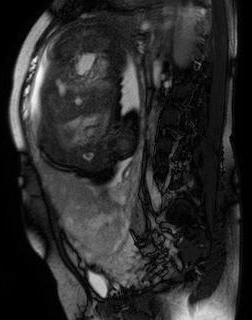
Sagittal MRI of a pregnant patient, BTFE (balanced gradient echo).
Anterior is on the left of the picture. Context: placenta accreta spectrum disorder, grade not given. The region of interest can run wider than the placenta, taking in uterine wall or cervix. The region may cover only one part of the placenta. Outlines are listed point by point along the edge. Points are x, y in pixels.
- From top to bottom the placental region of interest covers roughly 30% of the picture.
- It takes up about 7% of the picture's area.
Placental region of interest: outline 36,155 43,164 102,189 112,189 137,174 140,179 125,240 118,252 106,257 85,254 71,243 42,185.